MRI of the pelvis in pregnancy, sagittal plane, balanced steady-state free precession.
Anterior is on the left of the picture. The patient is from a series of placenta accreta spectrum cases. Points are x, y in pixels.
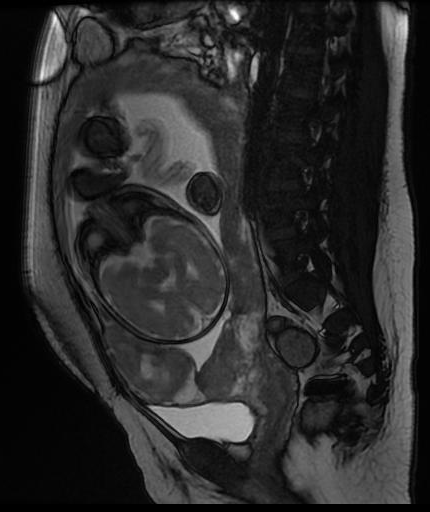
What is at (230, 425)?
Maternal bladder.
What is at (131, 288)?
Fetal brain.
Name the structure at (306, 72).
Maternal vertebral body.
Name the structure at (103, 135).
Fetal limb.
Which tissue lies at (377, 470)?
Subcutaneous fat.